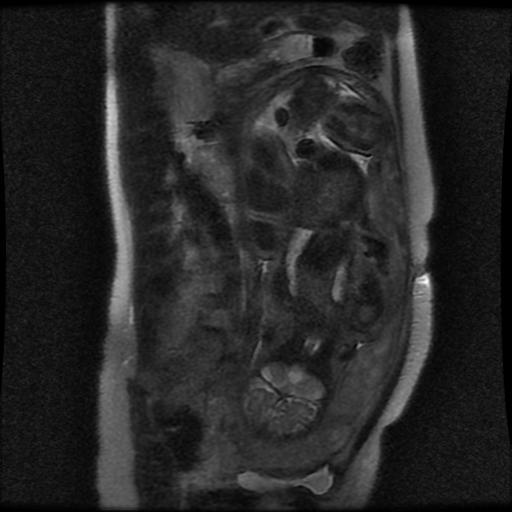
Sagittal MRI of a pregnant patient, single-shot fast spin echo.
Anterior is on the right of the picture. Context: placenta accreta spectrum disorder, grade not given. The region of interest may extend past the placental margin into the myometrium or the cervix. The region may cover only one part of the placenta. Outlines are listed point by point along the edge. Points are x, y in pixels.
The placenta accreta region of interest is at most about 10% as thick as it is long. It fills about 4% of the picture.
Position of the placenta accreta region of interest: outline 387,152 375,158 370,175 376,209 390,235 393,261 390,297 378,342 355,366 335,413 310,444 279,451 228,435 249,469 280,476 316,466 338,449 357,425 400,335 406,245 399,178.